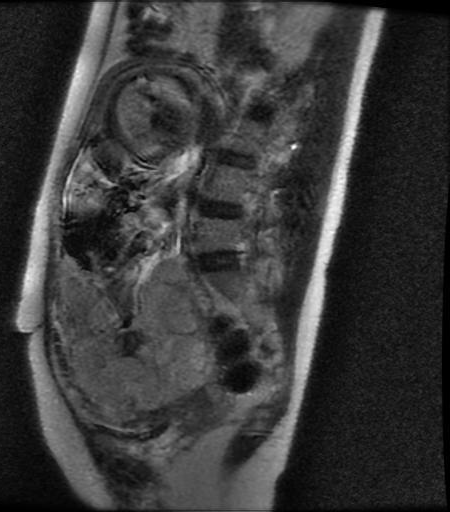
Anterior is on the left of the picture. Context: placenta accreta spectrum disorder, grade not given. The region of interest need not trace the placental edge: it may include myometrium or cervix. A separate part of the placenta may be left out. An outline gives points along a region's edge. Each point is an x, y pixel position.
Sagittal MRI of the gravid uterus, single-shot turbo spin echo (ssh-TSE).
- The placental region of interest takes up about 9% of the picture's area.
- It spans about 35% of the picture's height.
Placental region of interest: outline (61, 245) (126, 324) (138, 318) (145, 286) (163, 261) (187, 259) (206, 299) (210, 360) (226, 386) (220, 415) (197, 422) (171, 413) (122, 428) (76, 394) (53, 355) (49, 332) (49, 285).